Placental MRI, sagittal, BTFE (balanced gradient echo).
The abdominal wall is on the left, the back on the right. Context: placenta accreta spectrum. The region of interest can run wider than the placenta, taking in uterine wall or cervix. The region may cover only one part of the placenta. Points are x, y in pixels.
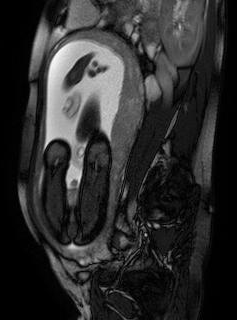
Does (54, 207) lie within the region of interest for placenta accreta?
No, it is outside.
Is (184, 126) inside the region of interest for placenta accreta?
No, it lies outside the region.
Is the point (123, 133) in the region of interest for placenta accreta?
Yes, it lies within the region.